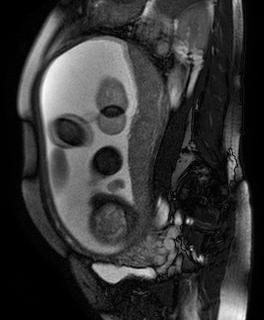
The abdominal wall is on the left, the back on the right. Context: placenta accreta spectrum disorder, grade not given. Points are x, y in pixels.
Placental MRI, sagittal, balanced SSFP.
Amniotic fluid: (59, 83), (82, 102) and (70, 200).
Fetal limb: (111, 92) and (106, 161).